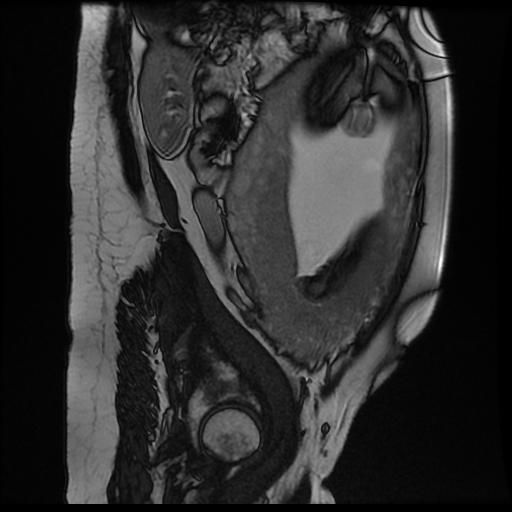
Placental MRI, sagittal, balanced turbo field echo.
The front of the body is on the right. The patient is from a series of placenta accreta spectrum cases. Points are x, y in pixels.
Amniotic fluid: (335, 154) and (324, 212).
Subcutaneous fat: (125, 244) and (95, 396).
Placenta: (279, 250) and (376, 275).
Hip bone: (174, 287).
Gluteal muscle: (132, 464).